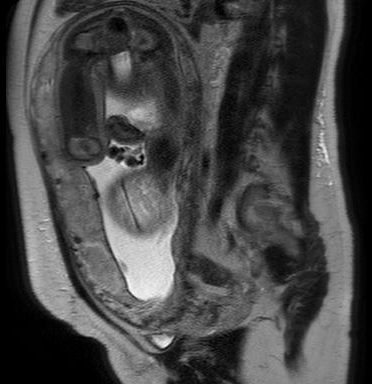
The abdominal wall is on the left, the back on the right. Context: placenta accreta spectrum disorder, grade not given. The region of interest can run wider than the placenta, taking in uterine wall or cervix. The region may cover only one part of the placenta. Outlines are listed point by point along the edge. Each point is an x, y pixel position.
MRI of the pelvis in pregnancy, sagittal plane, single-shot turbo spin echo (ssh-TSE).
The region of interest for placenta accreta takes up about 6% of the picture's area. From top to bottom the region covers roughly 75% of the picture.
Region of interest for placenta accreta: outline 60,32 52,85 60,144 70,161 82,168 89,179 105,242 129,294 150,302 134,314 109,311 82,272 59,213 51,177 30,116 33,72 46,42.